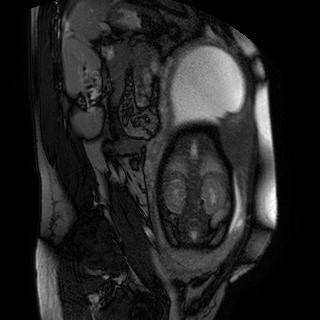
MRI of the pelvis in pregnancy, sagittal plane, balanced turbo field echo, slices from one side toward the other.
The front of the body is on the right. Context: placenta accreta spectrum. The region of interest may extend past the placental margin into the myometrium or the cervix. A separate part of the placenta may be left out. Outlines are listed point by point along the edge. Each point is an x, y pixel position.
Image 1: placenta accreta region of interest, outline 151,211 159,249 165,267 173,277 190,279 220,265 239,239 242,223 238,217 226,241 215,250 196,253 176,251 164,239.
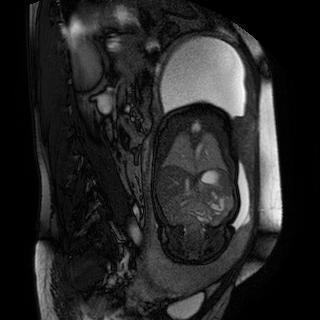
Image 2: region of interest, outline 145,195 147,227 136,274 140,296 150,299 190,294 209,286 236,261 247,239 250,207 238,235 221,258 207,265 185,267 168,262 159,251 154,217.
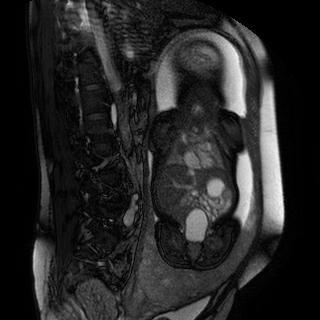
Image 3: region of interest, outline 144,189 142,223 126,299 127,309 132,314 152,316 186,305 212,291 230,273 251,237 255,223 255,199 253,191 254,210 228,261 214,271 195,273 168,265 158,254 152,215.
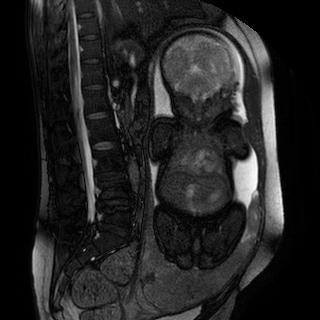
Image 4: region of interest, outline 146,170 141,252 129,301 138,314 160,316 194,306 218,294 244,263 256,240 262,202 257,189 253,197 247,234 234,257 224,267 200,271 183,270 166,262 154,242 152,201.
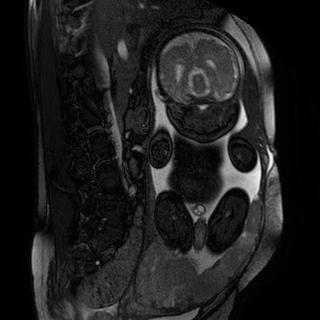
Image 5: region of interest, outline 148,170 143,243 133,280 125,293 125,302 133,311 158,316 178,313 206,301 228,284 247,264 254,251 264,217 258,197 233,247 213,267 198,276 195,274 197,268 169,249 156,229.
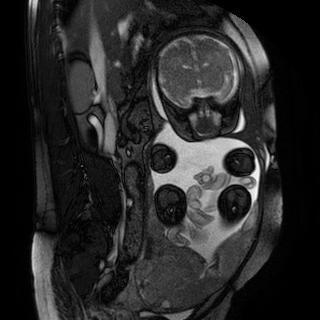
Image 6: region of interest, outline 145,180 143,233 134,272 137,288 151,310 173,311 197,304 215,292 248,254 259,224 259,199 242,229 205,262 165,237.
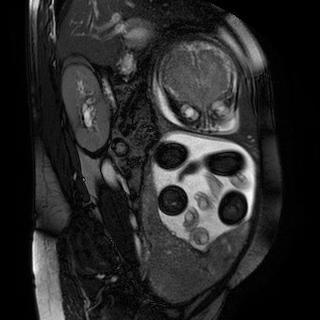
Image 7: region of interest, outline 147,157 138,213 144,275 166,299 180,301 219,281 245,245 251,220 217,238 204,251 166,231 155,205.
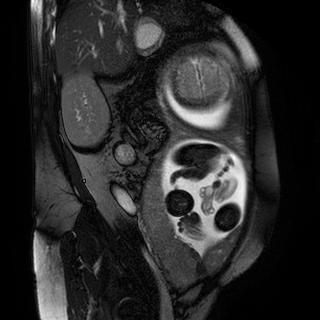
Image 8: region of interest, outline 160,158 154,159 145,177 139,223 153,258 172,289 180,291 227,261 241,237 243,224 220,244 206,247 202,257 197,255 174,231 164,211 158,178.
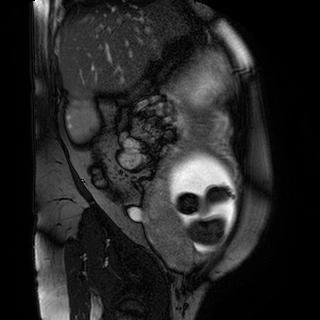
Image 9: region of interest, outline 166,163 158,169 143,197 143,225 148,243 162,262 173,269 190,272 212,253 196,250 171,208 165,182.
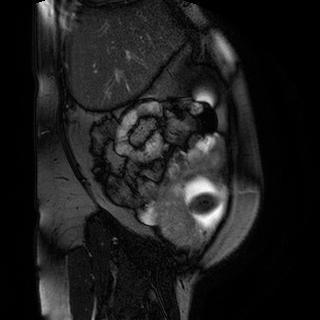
Image 10: region of interest, outline 186,180 174,183 162,191 157,211 161,227 167,236 183,245 196,247 203,242 209,228 191,217 184,207 183,191.